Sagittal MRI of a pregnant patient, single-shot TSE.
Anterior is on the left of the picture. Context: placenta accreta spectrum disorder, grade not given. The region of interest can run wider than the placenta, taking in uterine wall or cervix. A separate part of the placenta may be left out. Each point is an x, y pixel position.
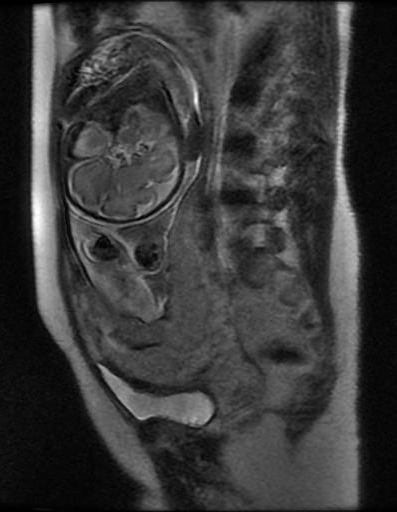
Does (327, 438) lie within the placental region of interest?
No.
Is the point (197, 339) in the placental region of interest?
Yes, it is inside.